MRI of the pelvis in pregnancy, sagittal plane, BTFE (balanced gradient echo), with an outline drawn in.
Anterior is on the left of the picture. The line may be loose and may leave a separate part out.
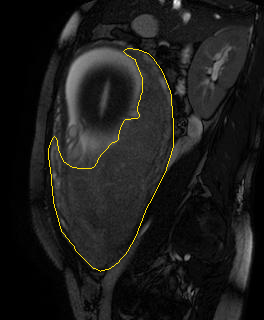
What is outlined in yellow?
The placental region of interest. It takes up about 15% of the picture's area. It spans about 70% of the picture's height.